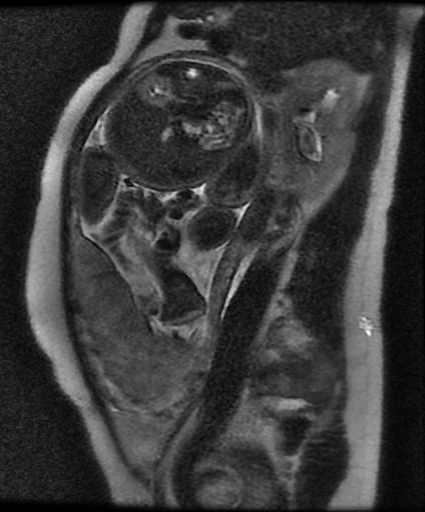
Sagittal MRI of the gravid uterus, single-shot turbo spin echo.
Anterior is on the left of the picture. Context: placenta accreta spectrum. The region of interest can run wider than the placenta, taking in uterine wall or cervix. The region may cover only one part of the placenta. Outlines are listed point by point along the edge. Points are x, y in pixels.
The placenta accreta region of interest takes up about 6% of the picture's area. At its thickest the region measures about 40% of its long extent.
{"placenta accreta region of interest": "outline (77, 233) (108, 257) (152, 333) (206, 340) (212, 348) (193, 401) (172, 410) (128, 412) (99, 391) (82, 361) (70, 314) (67, 261)"}